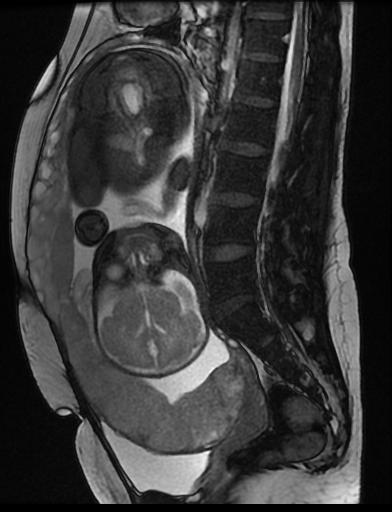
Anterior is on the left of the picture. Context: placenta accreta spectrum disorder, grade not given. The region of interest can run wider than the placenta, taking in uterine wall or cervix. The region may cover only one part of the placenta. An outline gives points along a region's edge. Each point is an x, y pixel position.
Sagittal MRI of a pregnant patient, two sequences at about the same level.
Image 1, BTFE (balanced gradient echo): placenta accreta region of interest, outline (66, 203) (72, 233) (67, 294) (104, 359) (161, 392) (172, 405) (225, 365) (231, 338) (254, 364) (266, 411) (264, 429) (222, 454) (219, 442) (191, 452) (161, 452) (127, 439) (88, 404) (61, 339) (30, 285) (27, 267) (28, 245) (35, 229).
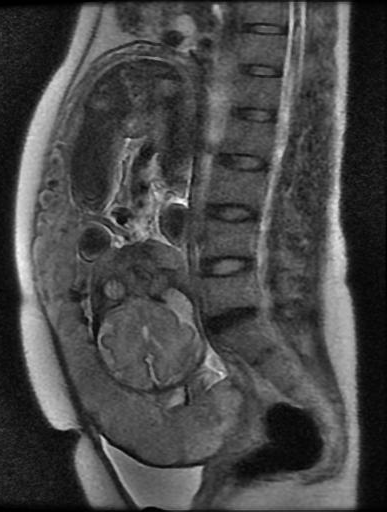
Image 2, single-shot turbo spin echo: region of interest, outline (65, 168) (75, 223) (71, 295) (94, 356) (119, 387) (173, 411) (218, 387) (236, 364) (251, 387) (251, 422) (235, 451) (185, 464) (144, 462) (122, 449) (77, 396) (32, 259) (37, 228) (56, 201).